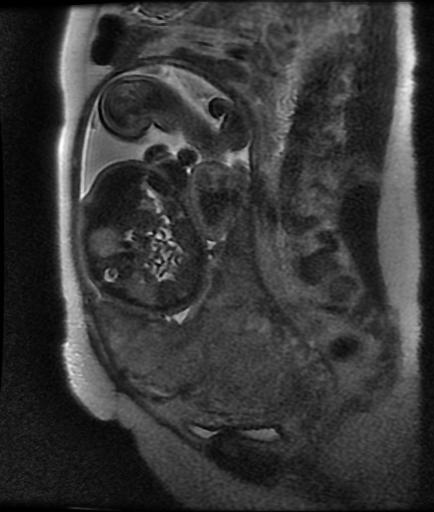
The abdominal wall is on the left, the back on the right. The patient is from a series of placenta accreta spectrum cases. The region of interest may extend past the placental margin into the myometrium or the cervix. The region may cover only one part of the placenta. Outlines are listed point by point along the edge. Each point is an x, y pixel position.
Sagittal MRI of the gravid uterus, single-shot turbo spin echo (ssh-TSE).
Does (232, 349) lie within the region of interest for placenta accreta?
Yes, it is inside.
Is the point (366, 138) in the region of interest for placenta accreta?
No, it lies outside the region.
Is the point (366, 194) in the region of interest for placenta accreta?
No, it is outside.
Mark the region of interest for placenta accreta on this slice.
Region of interest for placenta accreta: outline 248,203 265,293 333,371 329,412 298,432 273,423 218,422 178,395 145,394 107,353 95,304 186,322 209,290 226,235.